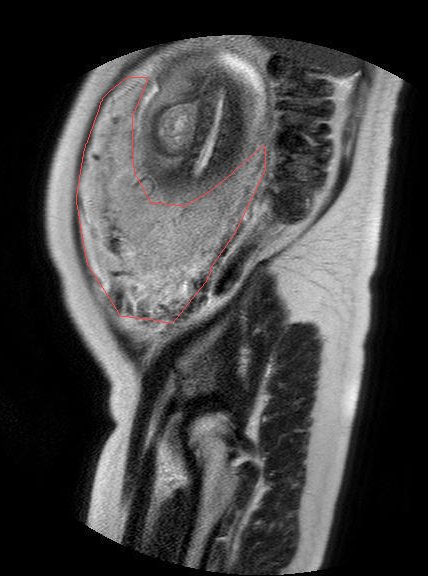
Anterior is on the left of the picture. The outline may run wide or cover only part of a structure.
Sagittal MRI of a pregnant patient, single-shot turbo spin echo (ssh-TSE), with an outline drawn in.
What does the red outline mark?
The placenta accreta region of interest. It fills about 8% of the picture. It spans about 40% of the picture's height.